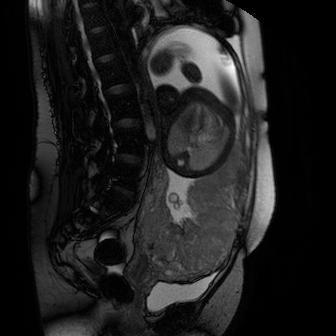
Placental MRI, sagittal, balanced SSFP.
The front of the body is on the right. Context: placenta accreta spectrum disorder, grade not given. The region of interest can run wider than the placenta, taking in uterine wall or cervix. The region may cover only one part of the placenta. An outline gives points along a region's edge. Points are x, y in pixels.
The region of interest for placenta accreta takes up about 10% of the picture's area. From top to bottom the region covers roughly 50% of the picture.
Region of interest for placenta accreta: outline (252, 123) (244, 124) (220, 168) (190, 189) (196, 220) (185, 220) (180, 227) (169, 218) (165, 168) (153, 148) (135, 219) (135, 255) (126, 265) (127, 276) (140, 290) (147, 290) (158, 280) (195, 281) (219, 269) (227, 258) (237, 238) (249, 185).